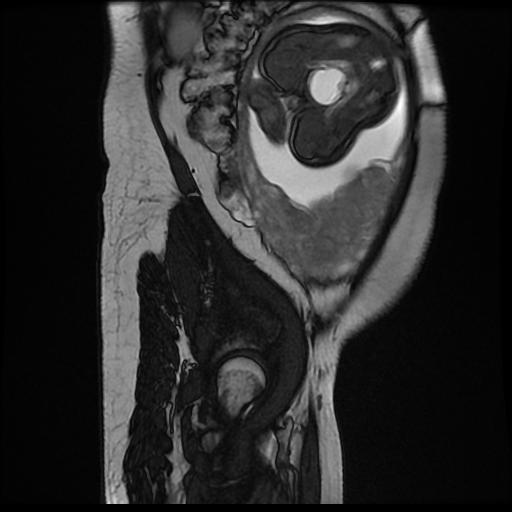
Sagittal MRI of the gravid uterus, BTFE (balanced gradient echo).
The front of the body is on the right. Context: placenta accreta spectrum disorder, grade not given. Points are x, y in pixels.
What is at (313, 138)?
Fetal limb.
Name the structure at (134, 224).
Subcutaneous fat.
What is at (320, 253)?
Placenta.
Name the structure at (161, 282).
Gluteal muscle.
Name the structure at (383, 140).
Amniotic fluid.